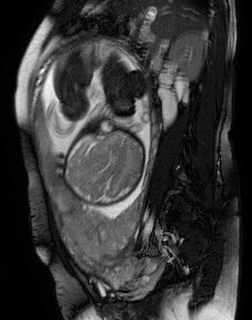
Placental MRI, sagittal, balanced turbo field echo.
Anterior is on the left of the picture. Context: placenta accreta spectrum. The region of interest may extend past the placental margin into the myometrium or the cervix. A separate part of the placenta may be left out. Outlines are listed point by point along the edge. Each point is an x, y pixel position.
The placenta accreta region of interest spans about 55% of the picture's height.
Position of the placenta accreta region of interest: outline (39, 100) (55, 172) (87, 209) (117, 219) (144, 194) (136, 241) (128, 253) (97, 273) (88, 275) (74, 262) (56, 228) (33, 128).